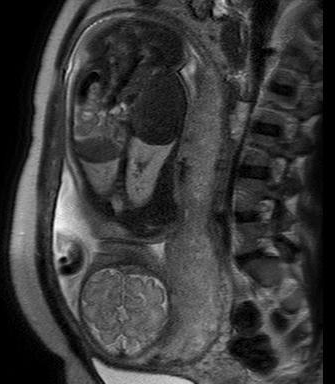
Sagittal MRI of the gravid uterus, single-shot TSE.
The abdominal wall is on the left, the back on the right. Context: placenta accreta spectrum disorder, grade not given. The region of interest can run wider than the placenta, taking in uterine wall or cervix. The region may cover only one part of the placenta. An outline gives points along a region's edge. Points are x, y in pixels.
Position of the placental region of interest: outline 214,67 226,88 220,223 234,282 228,350 245,377 237,383 195,380 155,365 175,318 169,248 190,211 181,160 195,104.
The region spans about 80% of the picture's height. At its thickest the region measures about 20% of its long extent.